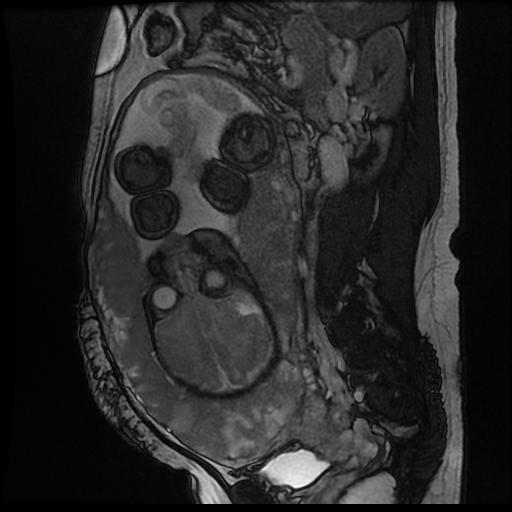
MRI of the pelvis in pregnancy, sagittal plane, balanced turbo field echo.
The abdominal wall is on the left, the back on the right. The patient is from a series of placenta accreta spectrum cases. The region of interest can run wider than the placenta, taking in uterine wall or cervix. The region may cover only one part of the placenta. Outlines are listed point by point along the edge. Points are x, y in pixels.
Placenta accreta region of interest: outline (285, 162) (294, 194) (303, 336) (346, 443) (339, 455) (295, 443) (246, 463) (212, 462) (158, 423) (124, 384) (93, 290) (100, 207) (107, 198) (137, 247) (147, 275) (142, 297) (148, 343) (165, 373) (199, 397) (238, 398) (270, 375) (283, 352) (272, 307) (248, 267) (241, 224) (256, 171).
The region spans about 60% of the picture's height. It takes up about 11% of the picture's area.